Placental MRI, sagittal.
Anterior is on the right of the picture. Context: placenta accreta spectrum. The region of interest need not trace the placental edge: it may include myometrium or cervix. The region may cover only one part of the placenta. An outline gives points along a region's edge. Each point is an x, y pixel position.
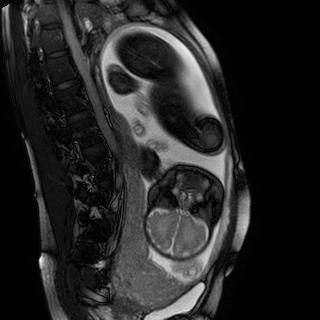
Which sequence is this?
Balanced turbo field echo.
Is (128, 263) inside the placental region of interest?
Yes, it lies within the region.
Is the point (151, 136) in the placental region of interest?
No, it is outside.
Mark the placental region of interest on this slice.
Placental region of interest: outline 110,109 106,111 121,151 128,188 120,237 111,259 109,307 115,317 131,317 164,307 193,283 177,283 144,259 146,245 139,228 144,193 135,147 123,116.